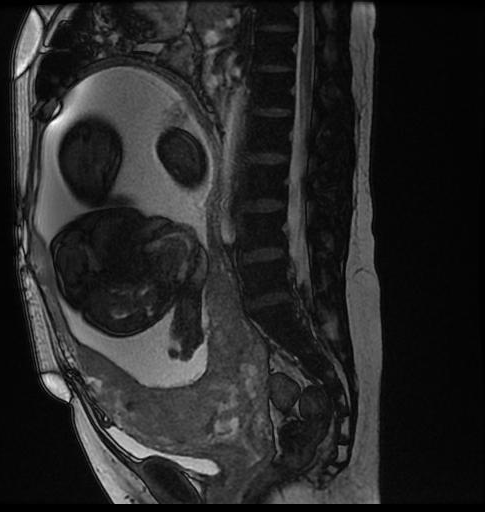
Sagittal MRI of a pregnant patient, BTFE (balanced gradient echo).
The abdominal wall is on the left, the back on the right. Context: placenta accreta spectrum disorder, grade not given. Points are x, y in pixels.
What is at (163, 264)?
Fetal trunk.
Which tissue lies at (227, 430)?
Placenta.
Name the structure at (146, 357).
Amniotic fluid.
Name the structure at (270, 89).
Maternal vertebral body.
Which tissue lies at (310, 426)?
Rectum or sigmoid colon.